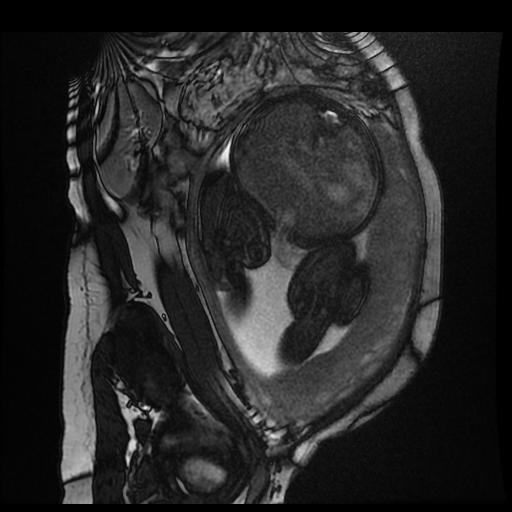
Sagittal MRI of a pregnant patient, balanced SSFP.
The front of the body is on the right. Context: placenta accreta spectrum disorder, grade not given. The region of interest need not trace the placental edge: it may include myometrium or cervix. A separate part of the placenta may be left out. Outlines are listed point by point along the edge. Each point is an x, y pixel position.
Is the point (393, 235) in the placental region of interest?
Yes.
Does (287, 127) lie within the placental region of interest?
No, it is outside.
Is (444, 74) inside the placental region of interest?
No, it lies outside the region.
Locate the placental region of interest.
Placental region of interest: outline 374,119 389,175 373,222 367,295 332,349 277,377 261,376 245,366 251,402 262,420 308,420 341,401 376,366 400,329 415,281 422,214 412,173 395,136.